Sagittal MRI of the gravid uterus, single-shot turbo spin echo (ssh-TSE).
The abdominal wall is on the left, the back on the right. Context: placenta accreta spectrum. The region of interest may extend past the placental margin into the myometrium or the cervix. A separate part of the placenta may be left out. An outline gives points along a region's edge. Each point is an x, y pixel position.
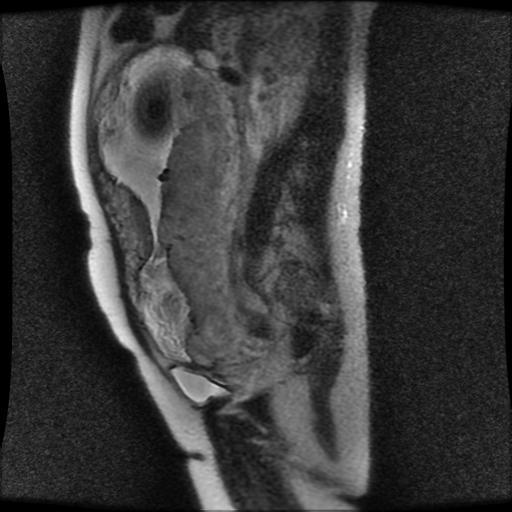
Measurements: The placenta accreta region of interest takes up about 7% of the picture's area.
Position of the placenta accreta region of interest: outline 191,66 204,66 237,126 231,277 256,342 252,372 201,372 186,352 194,322 159,227 173,143 195,121 186,88.